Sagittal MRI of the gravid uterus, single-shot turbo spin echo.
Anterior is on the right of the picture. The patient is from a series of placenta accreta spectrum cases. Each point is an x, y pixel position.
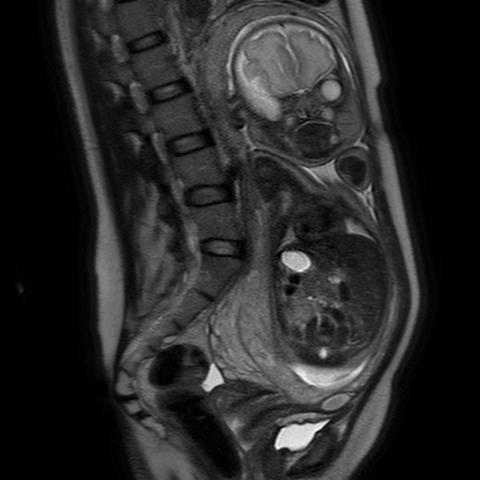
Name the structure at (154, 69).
Maternal vertebral body.
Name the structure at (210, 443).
Rectum or sigmoid colon.
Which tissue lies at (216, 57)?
Placenta.
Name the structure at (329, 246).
Fetal trunk.
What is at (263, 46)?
Fetal brain.